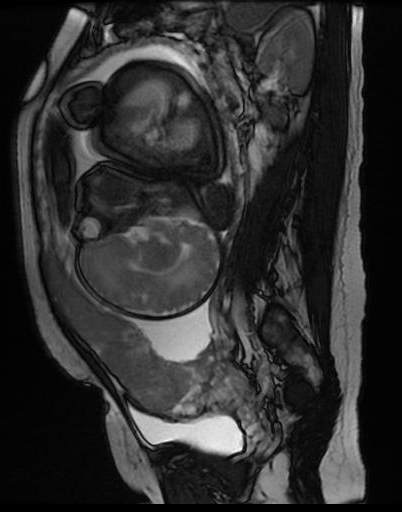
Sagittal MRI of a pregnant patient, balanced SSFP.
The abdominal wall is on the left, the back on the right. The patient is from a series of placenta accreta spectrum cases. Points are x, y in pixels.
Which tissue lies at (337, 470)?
Subcutaneous fat.
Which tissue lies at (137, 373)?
Placenta.
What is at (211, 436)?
Maternal bladder.
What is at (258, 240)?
Iliopsoas muscle.
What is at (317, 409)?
Gluteal muscle.